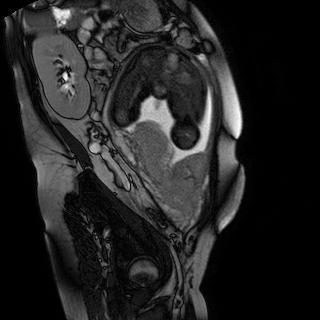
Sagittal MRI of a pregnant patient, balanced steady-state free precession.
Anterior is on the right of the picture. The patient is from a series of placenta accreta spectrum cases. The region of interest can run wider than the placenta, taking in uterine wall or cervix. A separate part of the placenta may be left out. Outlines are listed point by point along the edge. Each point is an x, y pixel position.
Position of the region of interest for placenta accreta: outline 146,121 140,121 128,133 115,130 111,137 124,159 177,227 186,229 197,217 205,199 208,185 207,157 201,154 190,156 170,167 172,153 165,136 151,122.
At its thickest the region measures about 40% of its long extent.